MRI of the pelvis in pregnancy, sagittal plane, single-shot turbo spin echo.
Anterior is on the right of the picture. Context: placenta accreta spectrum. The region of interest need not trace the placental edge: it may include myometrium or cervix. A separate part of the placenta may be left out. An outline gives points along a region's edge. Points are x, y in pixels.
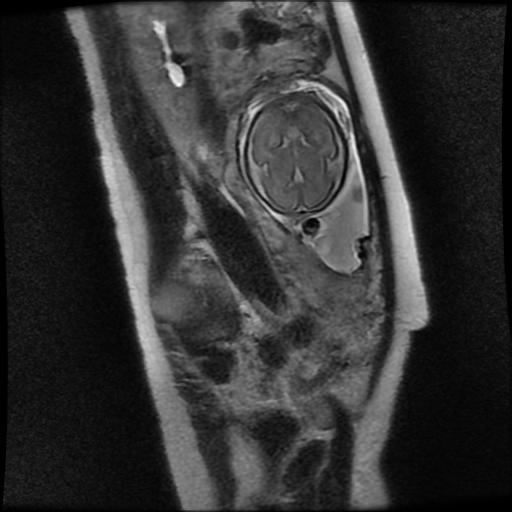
- The placental region of interest fills about 4% of the picture.
- It spans about 35% of the picture's height.
Placental region of interest: outline 250,201 273,263 316,325 299,385 336,380 363,365 378,350 382,316 372,212 357,266 345,272 325,269 298,237.